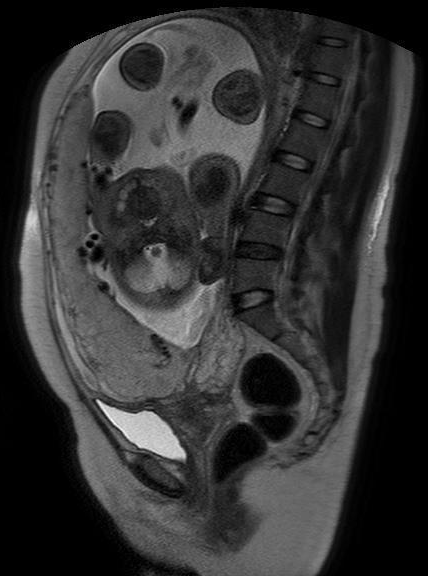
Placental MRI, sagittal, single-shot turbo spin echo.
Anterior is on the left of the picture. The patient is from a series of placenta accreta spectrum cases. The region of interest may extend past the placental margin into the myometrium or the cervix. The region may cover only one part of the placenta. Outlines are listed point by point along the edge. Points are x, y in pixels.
Measurements: The placenta accreta region of interest takes up about 9% of the picture's area.
Placenta accreta region of interest: outline (75, 87) (85, 87) (92, 102) (82, 160) (86, 215) (78, 240) (81, 262) (94, 283) (139, 326) (181, 350) (193, 352) (203, 341) (227, 292) (243, 331) (243, 348) (227, 391) (203, 403) (230, 404) (230, 409) (203, 444) (155, 406) (111, 401) (88, 388) (64, 343) (43, 227) (42, 188) (56, 123).